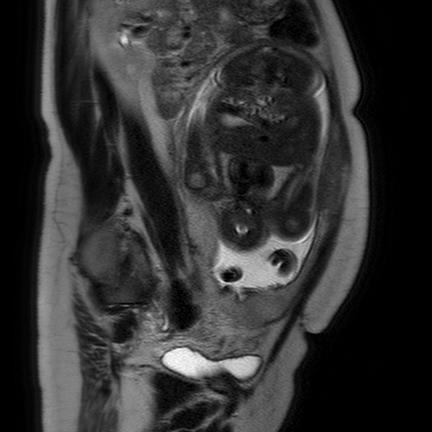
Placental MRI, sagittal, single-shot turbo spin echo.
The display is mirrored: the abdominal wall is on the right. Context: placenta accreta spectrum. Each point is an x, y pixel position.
Maternal kidney: (131, 65).
Paraspinal muscle: (73, 85).
Fetal trunk: (279, 143).
Subcutaneous fat: (67, 202) and (267, 383).
Iliopsoas muscle: (166, 230).
Placenta: (268, 300) and (224, 326).